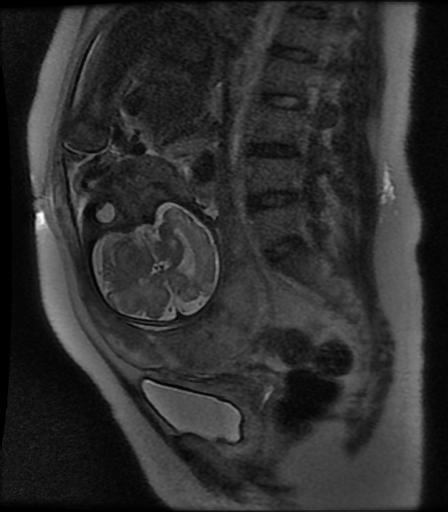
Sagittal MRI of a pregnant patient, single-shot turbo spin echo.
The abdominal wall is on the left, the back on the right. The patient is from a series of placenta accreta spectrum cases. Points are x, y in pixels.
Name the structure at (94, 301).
Myometrium.
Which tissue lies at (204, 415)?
Maternal bladder.
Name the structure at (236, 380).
Cervix.
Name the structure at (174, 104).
Fetal trunk.